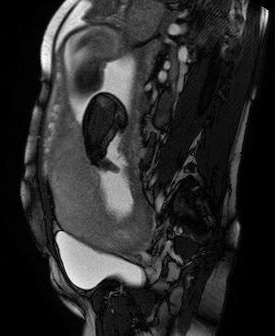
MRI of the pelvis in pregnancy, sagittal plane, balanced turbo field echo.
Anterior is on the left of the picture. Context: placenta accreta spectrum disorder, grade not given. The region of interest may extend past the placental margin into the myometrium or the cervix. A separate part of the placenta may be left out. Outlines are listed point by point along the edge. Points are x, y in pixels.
- The placental region of interest takes up about 10% of the picture's area.
Placental region of interest: outline 138,88 145,101 140,118 140,186 154,212 153,236 142,250 104,252 67,232 55,218 43,173 44,132 48,120 69,106 87,159 97,174 103,207 113,212 114,222 121,220 135,207 130,158 121,145 132,124.